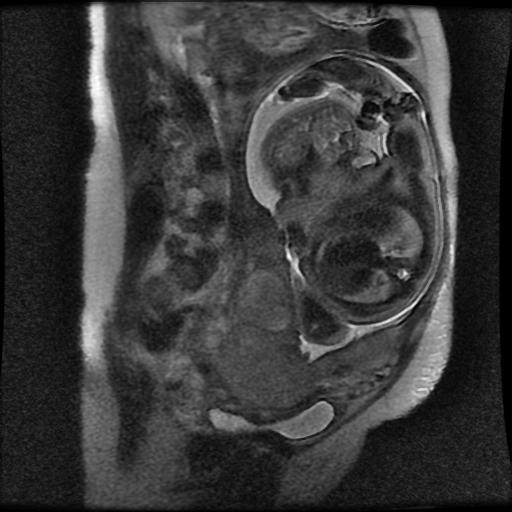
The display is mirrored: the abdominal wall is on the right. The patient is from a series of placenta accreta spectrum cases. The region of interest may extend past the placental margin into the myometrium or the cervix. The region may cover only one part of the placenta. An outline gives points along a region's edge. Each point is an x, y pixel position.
Sagittal MRI of the gravid uterus, single-shot TSE.
Placenta accreta region of interest: outline (236, 192) (230, 195) (218, 269) (191, 333) (206, 383) (225, 407) (268, 418) (314, 398) (349, 397) (374, 385) (396, 366) (407, 322) (309, 362) (297, 339) (281, 232) (265, 209).
- The region fills about 8% of the picture.